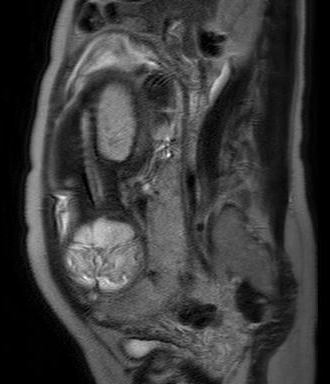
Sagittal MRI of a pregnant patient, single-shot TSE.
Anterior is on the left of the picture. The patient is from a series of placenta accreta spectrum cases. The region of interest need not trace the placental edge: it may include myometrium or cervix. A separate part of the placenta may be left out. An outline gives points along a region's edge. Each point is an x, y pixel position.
Placental region of interest: outline 179,147 182,148 186,280 164,318 142,324 103,323 84,313 87,305 122,295 149,269 149,195 156,177.
The region spans about 45% of the picture's height. It fills about 6% of the picture.